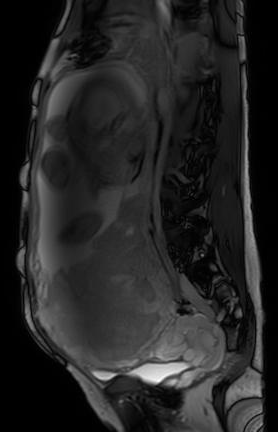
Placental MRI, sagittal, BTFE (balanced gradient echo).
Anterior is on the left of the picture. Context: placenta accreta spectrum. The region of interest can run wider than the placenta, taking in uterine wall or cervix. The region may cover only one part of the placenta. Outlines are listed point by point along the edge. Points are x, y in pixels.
- The placenta accreta region of interest is at most about 60% as thick as it is long.
Position of the placenta accreta region of interest: outline (150, 190) (149, 231) (169, 277) (175, 312) (178, 317) (202, 315) (219, 328) (222, 354) (210, 367) (196, 368) (181, 359) (147, 360) (122, 371) (88, 368) (41, 329) (34, 295) (45, 298) (59, 271) (64, 274) (91, 257) (96, 238) (116, 220) (124, 198).